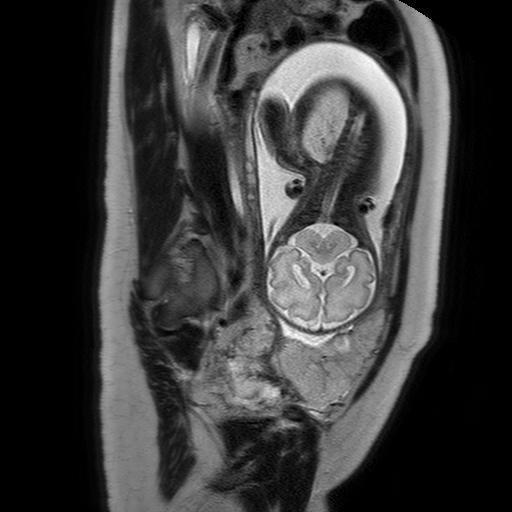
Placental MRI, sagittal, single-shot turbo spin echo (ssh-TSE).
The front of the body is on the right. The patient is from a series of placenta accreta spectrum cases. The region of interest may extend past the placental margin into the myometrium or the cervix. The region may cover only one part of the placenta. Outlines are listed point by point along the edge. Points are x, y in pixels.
Measurements: The placenta accreta region of interest takes up about 4% of the picture's area.
Placenta accreta region of interest: outline 394,241 372,314 322,353 276,334 274,316 257,281 253,248 248,309 225,356 227,400 242,405 294,401 325,411 339,403 379,348 392,295.